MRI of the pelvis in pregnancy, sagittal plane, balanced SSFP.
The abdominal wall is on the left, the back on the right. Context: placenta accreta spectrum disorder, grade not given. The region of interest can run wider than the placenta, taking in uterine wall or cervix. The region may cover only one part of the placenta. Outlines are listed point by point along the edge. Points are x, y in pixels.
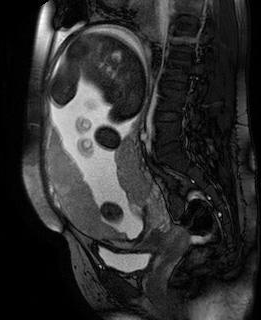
The placenta accreta region of interest takes up about 10% of the picture's area.
Placenta accreta region of interest: outline 138,120 139,149 162,191 170,223 189,233 188,246 180,254 173,256 120,249 84,234 52,199 44,171 43,148 52,123 60,149 75,162 81,181 88,187 98,220 125,234 130,241 134,240 144,229 144,220 130,208 130,200 122,186 117,168 116,152.